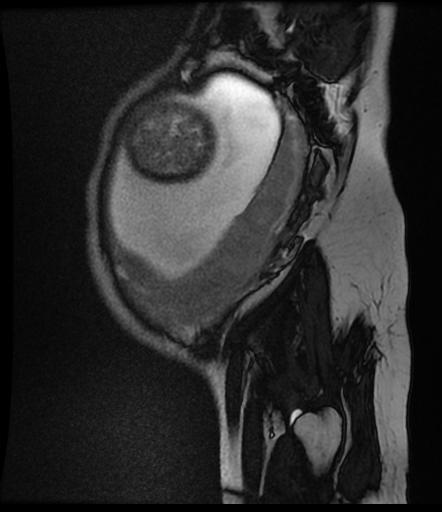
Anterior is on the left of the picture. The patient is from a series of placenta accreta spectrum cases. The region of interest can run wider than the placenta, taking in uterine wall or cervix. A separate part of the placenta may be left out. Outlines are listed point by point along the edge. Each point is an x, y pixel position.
Sagittal MRI of the gravid uterus.
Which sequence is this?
BTFE (balanced gradient echo).
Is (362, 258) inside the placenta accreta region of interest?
No, it lies outside the region.
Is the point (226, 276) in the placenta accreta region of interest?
Yes, it is inside.
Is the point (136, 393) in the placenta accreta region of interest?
No.
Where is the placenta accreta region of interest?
Placenta accreta region of interest: outline (283, 94) (299, 115) (308, 138) (308, 163) (295, 210) (250, 293) (210, 340) (186, 345) (142, 319) (116, 285) (107, 251) (107, 216) (118, 242) (166, 279) (184, 275) (207, 260) (236, 216) (251, 202) (272, 164) (285, 118).